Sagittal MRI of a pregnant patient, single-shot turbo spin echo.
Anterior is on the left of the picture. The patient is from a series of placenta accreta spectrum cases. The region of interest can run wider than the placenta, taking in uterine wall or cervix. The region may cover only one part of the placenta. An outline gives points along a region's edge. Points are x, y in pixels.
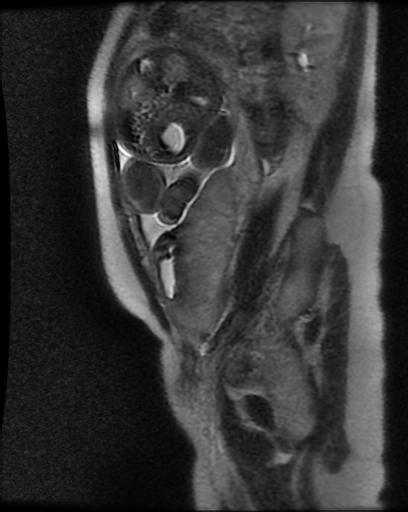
Position of the region of interest for placenta accreta: outline 254,156 258,156 262,183 241,243 227,307 208,334 182,333 161,310 161,301 177,299 178,244 187,217 210,177.
Measurements: From top to bottom the region covers roughly 35% of the picture.